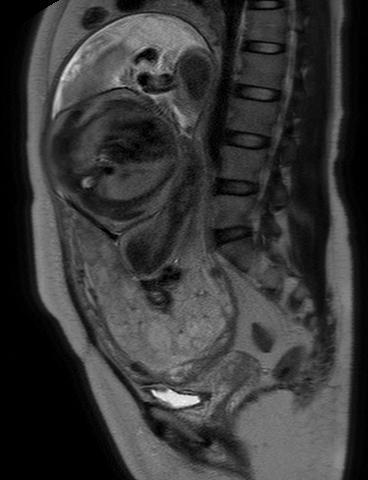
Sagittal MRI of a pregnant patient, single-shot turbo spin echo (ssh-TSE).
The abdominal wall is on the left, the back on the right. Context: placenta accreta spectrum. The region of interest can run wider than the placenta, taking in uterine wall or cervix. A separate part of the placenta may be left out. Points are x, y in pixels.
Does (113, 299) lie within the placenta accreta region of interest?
Yes.
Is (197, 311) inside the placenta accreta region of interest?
Yes.
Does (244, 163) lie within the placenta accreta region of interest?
No.